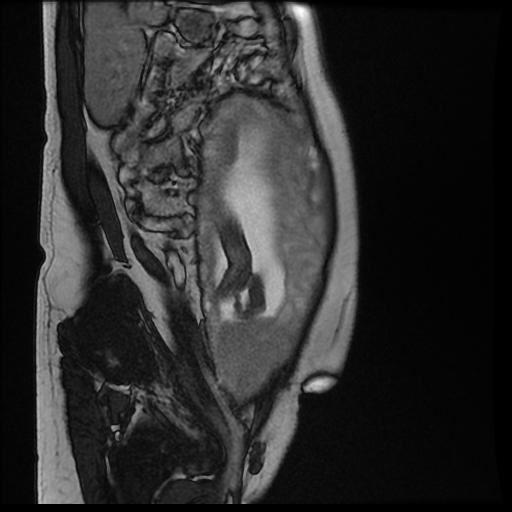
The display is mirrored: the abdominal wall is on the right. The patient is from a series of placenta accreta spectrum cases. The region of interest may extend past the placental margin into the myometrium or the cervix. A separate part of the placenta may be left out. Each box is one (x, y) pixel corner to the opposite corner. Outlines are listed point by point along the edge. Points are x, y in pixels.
Sagittal MRI of a pregnant patient, BTFE (balanced gradient echo), slices from one side toward the other.
Image 1: region of interest for placenta accreta, box (213, 317) to (302, 403).
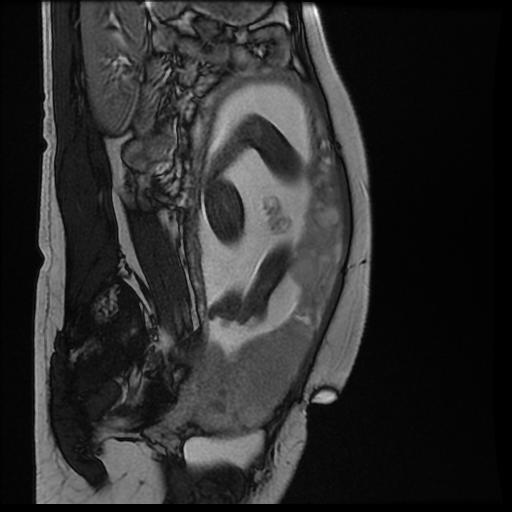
Image 2: region of interest, outline 337,280 302,294 281,327 245,340 240,358 231,361 212,342 180,396 182,417 214,436 245,432 267,419 312,353.
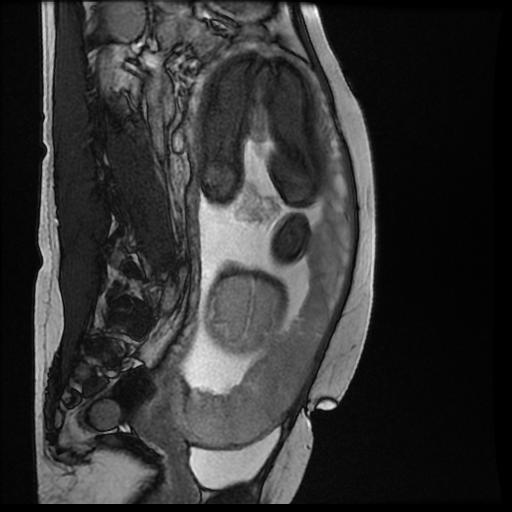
Image 3: region of interest, outline 313,229 308,251 310,284 298,318 252,365 237,389 224,396 203,395 172,369 157,369 159,391 140,403 134,422 158,448 169,450 188,442 234,448 249,444 284,421 320,351 342,287 341,257 327,237.
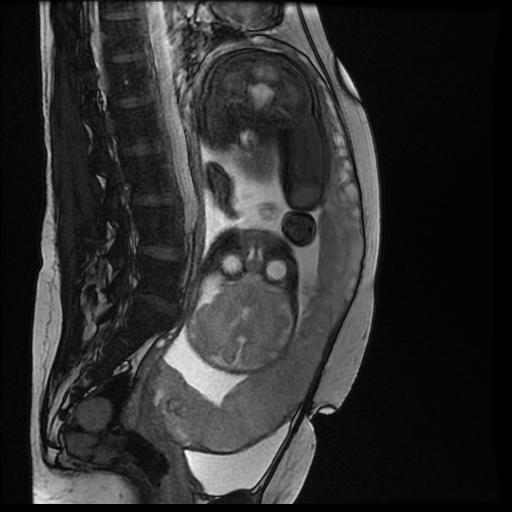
Image 4: region of interest, outline 332,208 323,212 321,220 318,274 322,288 311,299 302,332 286,357 274,369 244,379 228,395 222,409 212,409 175,370 147,352 122,415 128,428 154,445 226,453 274,432 297,410 309,392 331,335 356,294 364,253 362,226.
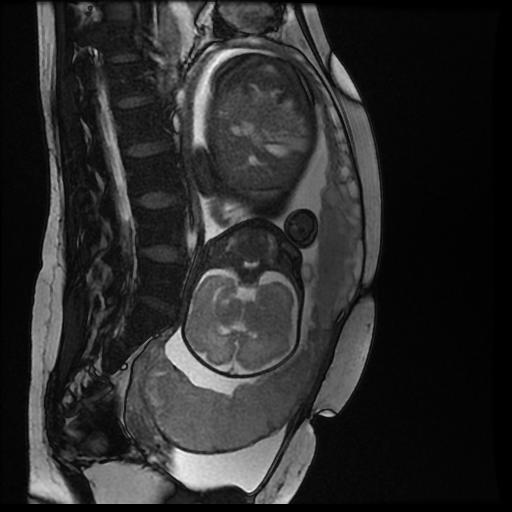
Image 5: region of interest, outline 324,190 309,337 298,358 283,372 260,384 241,385 233,398 227,398 195,388 167,360 161,342 149,343 130,367 124,415 132,433 151,440 154,421 173,444 190,451 219,452 244,446 284,425 308,390 363,268 363,236 356,214 343,196.
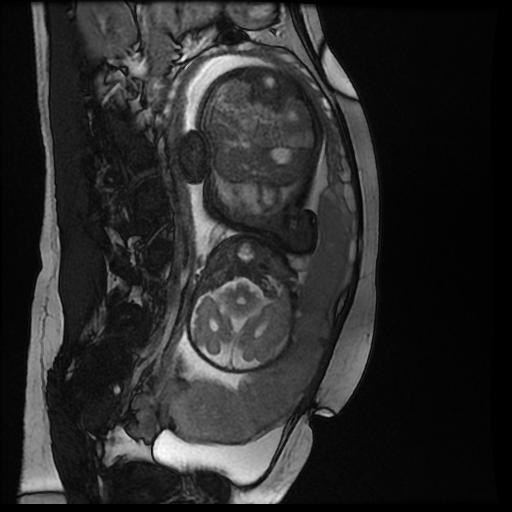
Image 6: region of interest, outline 331,190 322,192 320,252 300,291 287,351 267,369 247,375 238,392 212,381 184,384 168,350 155,393 161,427 189,441 230,444 257,437 290,412 321,359 355,256 354,218 344,197.
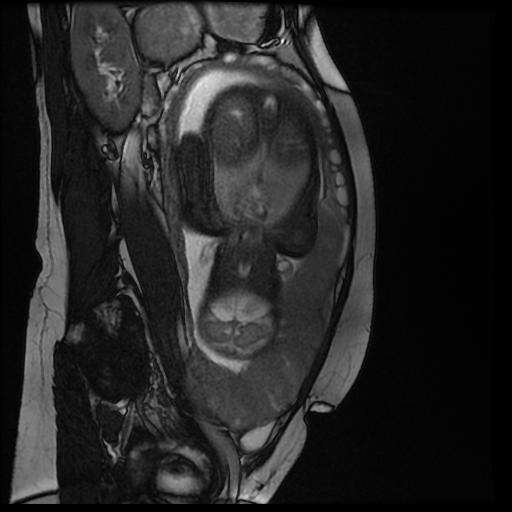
Image 7: region of interest, outline 328,203 320,204 314,250 286,283 282,334 267,354 236,373 195,342 190,348 187,390 202,411 234,433 278,416 296,398 329,326 351,231 342,211.
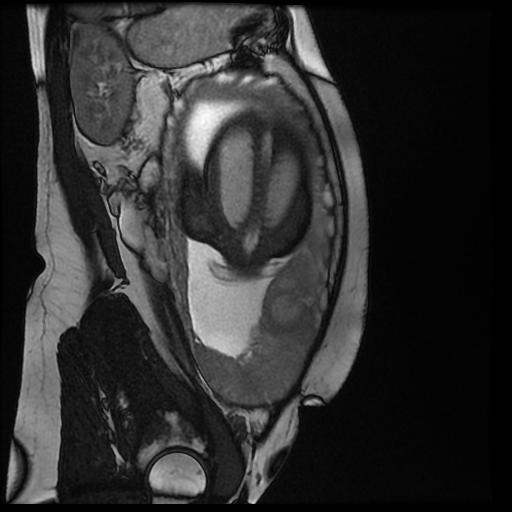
Image 8: region of interest, outline 318,233 309,234 267,291 263,320 248,360 241,365 212,348 196,345 201,372 229,405 258,408 276,402 296,385 327,303 332,257 328,239.
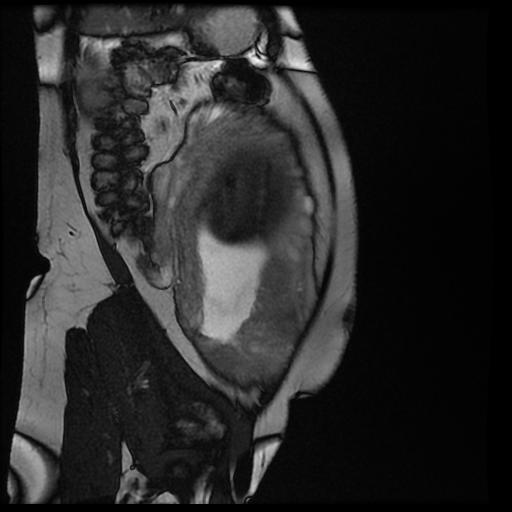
Image 9: region of interest, outline 282,256 269,258 256,303 234,340 216,342 192,331 202,357 237,387 262,385 276,378 301,334 304,302.